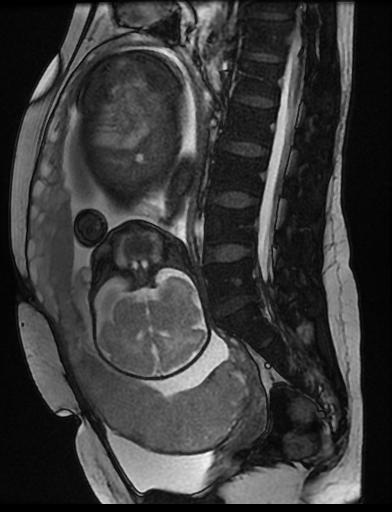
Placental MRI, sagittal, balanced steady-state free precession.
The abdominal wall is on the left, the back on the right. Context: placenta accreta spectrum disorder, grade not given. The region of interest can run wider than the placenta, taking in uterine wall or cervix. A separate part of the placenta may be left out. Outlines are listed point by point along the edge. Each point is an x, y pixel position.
From top to bottom the placenta accreta region of interest covers roughly 50% of the picture. It takes up about 8% of the picture's area.
Position of the placenta accreta region of interest: outline (66, 197) (72, 303) (92, 355) (109, 371) (159, 391) (167, 400) (198, 387) (217, 366) (230, 361) (235, 347) (245, 346) (265, 394) (264, 430) (250, 442) (217, 447) (220, 440) (203, 451) (159, 451) (126, 438) (91, 406) (72, 373) (48, 292) (48, 230) (53, 212).